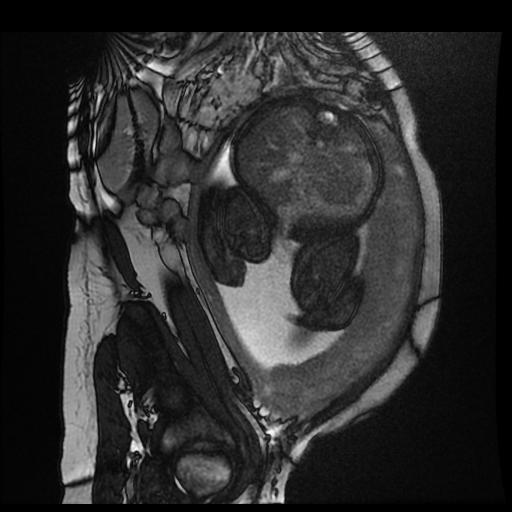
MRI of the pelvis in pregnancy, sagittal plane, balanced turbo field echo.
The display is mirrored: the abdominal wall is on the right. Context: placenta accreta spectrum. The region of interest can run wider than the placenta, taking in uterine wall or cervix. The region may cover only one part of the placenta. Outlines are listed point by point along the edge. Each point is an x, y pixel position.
Region of interest for placenta accreta: outline 371,117 388,180 373,221 362,300 352,329 333,347 267,372 248,367 258,393 279,417 309,414 336,398 393,338 411,294 417,255 413,192 391,132.
The region takes up about 5% of the picture's area.